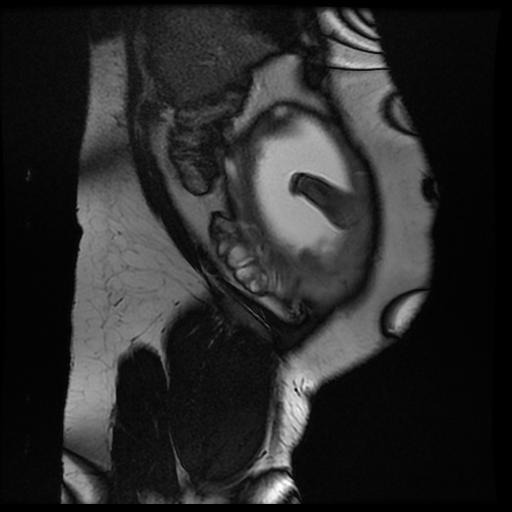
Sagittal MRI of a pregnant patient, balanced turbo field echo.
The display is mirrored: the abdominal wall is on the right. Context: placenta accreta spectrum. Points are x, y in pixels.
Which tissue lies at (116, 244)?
Subcutaneous fat.
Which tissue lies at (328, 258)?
Placenta.
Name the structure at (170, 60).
Maternal liver.